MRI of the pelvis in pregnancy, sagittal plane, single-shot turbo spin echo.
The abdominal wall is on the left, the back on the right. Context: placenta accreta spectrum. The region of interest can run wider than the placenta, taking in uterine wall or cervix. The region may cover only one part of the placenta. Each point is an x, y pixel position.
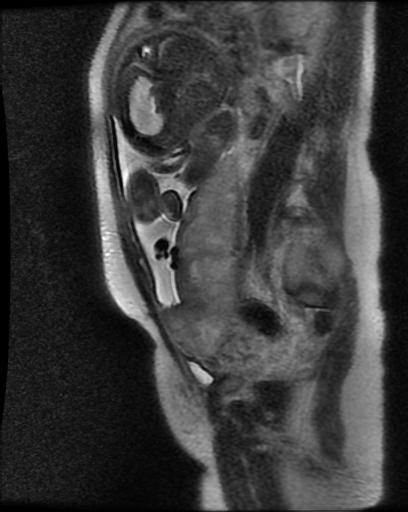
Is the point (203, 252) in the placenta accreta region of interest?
Yes, it lies within the region.
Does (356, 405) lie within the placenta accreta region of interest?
No.
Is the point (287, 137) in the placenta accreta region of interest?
No.